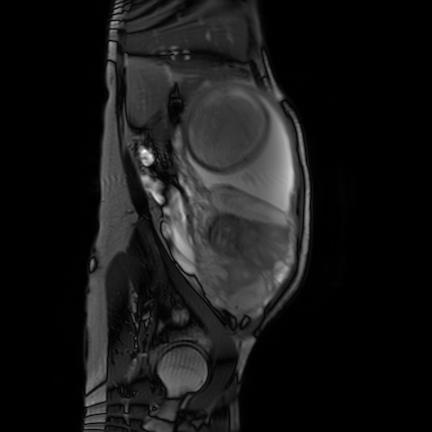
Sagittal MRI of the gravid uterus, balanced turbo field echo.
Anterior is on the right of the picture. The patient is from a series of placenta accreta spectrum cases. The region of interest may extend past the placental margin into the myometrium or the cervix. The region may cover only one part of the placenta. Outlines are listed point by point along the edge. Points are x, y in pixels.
At its thickest the region of interest for placenta accreta measures about 75% of its long extent. It takes up about 6% of the picture's area.
Region of interest for placenta accreta: outline 233,187 184,194 196,276 208,302 237,317 260,309 274,296 291,271 296,231 286,212.